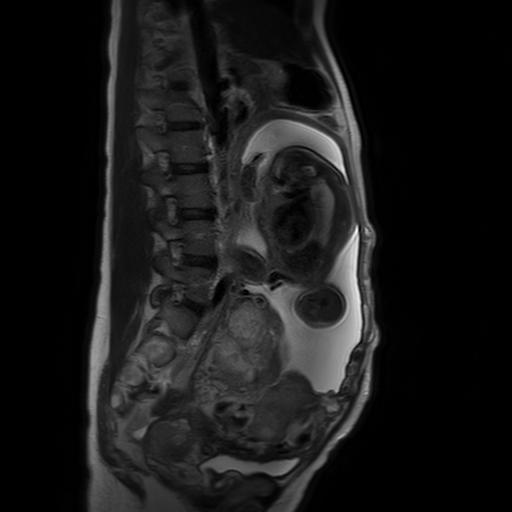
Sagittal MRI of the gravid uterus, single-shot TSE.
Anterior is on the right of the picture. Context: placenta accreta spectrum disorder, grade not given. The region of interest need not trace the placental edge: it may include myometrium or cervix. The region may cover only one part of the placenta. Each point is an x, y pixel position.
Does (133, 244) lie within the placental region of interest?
No, it is outside.
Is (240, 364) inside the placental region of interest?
Yes, it is inside.
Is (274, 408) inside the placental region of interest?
Yes.